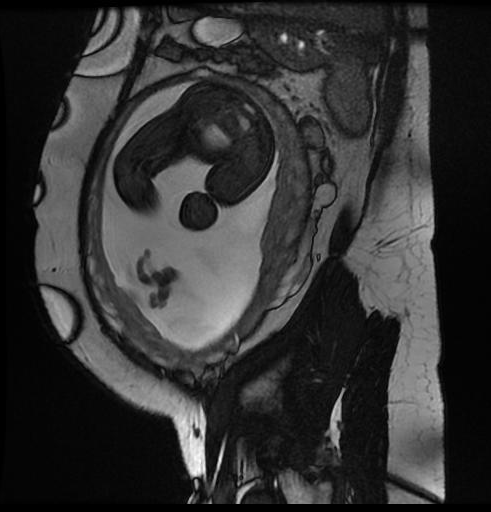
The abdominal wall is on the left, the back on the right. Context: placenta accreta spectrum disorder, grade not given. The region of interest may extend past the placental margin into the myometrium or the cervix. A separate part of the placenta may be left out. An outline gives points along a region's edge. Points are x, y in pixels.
MRI of the pelvis in pregnancy, sagittal plane, BTFE (balanced gradient echo).
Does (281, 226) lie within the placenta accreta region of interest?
Yes, it lies within the region.
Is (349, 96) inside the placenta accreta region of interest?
No, it is outside.
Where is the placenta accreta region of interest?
Placenta accreta region of interest: outline (234, 77) (250, 80) (272, 93) (294, 119) (306, 164) (307, 212) (266, 313) (227, 356) (190, 371) (152, 359) (111, 322) (95, 288) (85, 249) (86, 208) (101, 153) (123, 119) (112, 138) (100, 187) (101, 259) (121, 293) (169, 344) (202, 348) (228, 334) (246, 308) (260, 272) (266, 219) (279, 176) (278, 129) (273, 116) (253, 91) (230, 79).